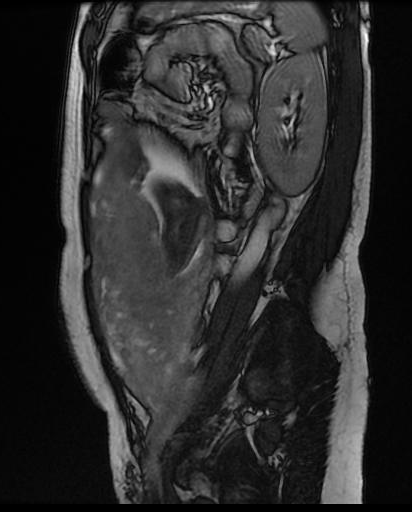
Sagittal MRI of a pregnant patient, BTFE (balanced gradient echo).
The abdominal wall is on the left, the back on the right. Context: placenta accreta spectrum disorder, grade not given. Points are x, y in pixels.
Position of the paraspinal muscle: (343, 125).
Position of the maternal kidney: (281, 164).
Position of the placenta: (140, 231).
Position of the hip bone: (295, 309).
Position of the gluteal muscle: (305, 443).
Position of the subcutaneous fat: (340, 479).